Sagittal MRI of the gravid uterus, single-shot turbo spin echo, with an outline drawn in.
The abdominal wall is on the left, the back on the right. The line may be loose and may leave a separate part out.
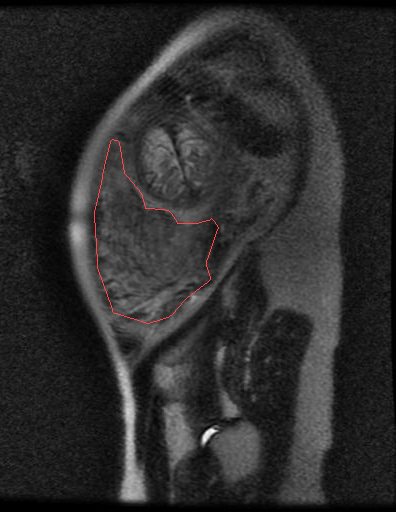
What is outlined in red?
The region of interest for placenta accreta. It spans about 35% of the picture's height.